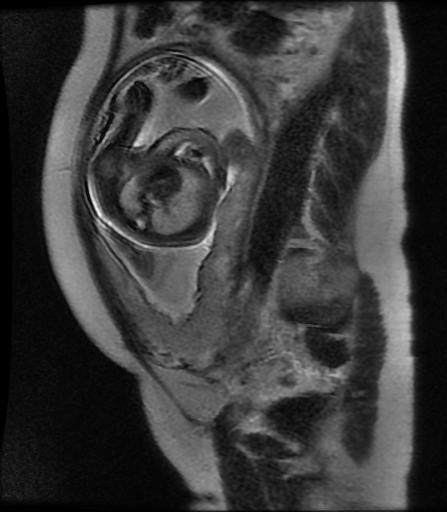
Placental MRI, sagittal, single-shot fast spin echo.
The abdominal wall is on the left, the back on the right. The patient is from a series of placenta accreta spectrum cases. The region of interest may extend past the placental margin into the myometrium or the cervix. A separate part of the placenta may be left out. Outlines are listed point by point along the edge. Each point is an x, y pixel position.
Placenta accreta region of interest: outline 264,119 267,156 250,205 238,276 238,317 216,361 206,370 170,368 152,359 142,344 102,269 96,233 125,266 151,309 178,324 188,322 200,298 203,266 217,241 220,209 257,151.
The region takes up about 5% of the picture's area. From top to bottom the region covers roughly 50% of the picture.